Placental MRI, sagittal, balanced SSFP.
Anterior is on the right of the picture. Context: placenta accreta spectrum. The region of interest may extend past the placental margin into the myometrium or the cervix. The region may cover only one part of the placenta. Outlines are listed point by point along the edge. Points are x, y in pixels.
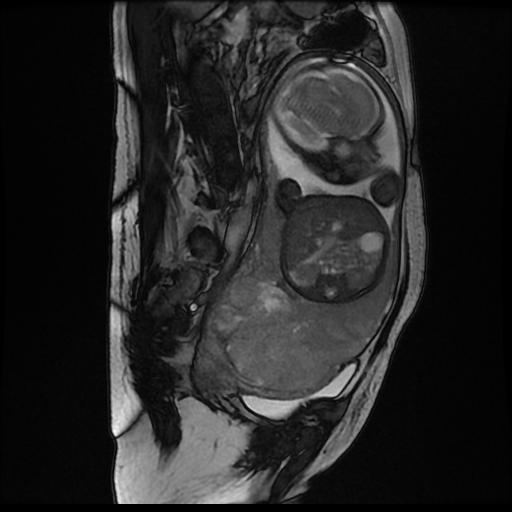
From top to bottom the placental region of interest covers roughly 45% of the picture. It takes up about 8% of the picture's area.
{"placental region of interest": "outline 272,160 263,171 254,235 203,319 193,384 204,395 306,398 363,349 392,302 399,210 385,272 371,295 314,305 284,283 278,263 282,213 272,192 278,168"}